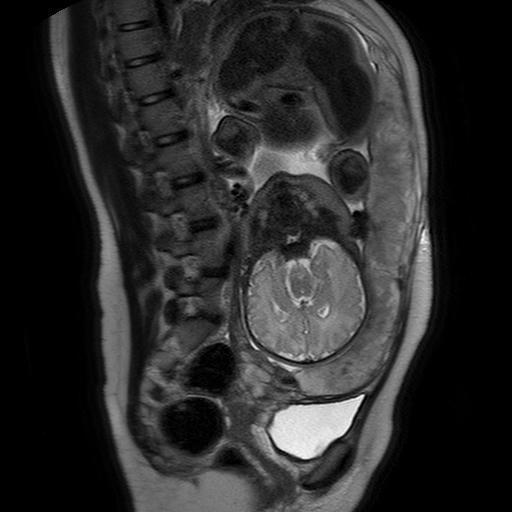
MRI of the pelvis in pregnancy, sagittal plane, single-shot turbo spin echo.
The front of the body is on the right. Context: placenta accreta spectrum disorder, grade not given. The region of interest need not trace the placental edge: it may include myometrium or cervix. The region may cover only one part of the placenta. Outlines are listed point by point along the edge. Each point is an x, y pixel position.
Placenta accreta region of interest: outline (374, 44) (369, 54) (378, 63) (378, 103) (367, 193) (371, 228) (364, 246) (372, 295) (368, 326) (341, 357) (292, 373) (312, 402) (355, 393) (373, 380) (390, 357) (405, 308) (422, 201) (420, 162) (400, 76).
The region is at most about 15% as thick as it is long. From top to bottom the region covers roughly 70% of the picture.